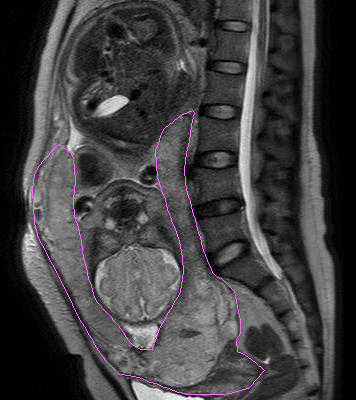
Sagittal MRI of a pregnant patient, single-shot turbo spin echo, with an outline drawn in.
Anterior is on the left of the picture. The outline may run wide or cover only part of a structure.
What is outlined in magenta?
The region of interest for placenta accreta. It takes up about 14% of the picture's area. From top to bottom the region covers roughly 70% of the picture.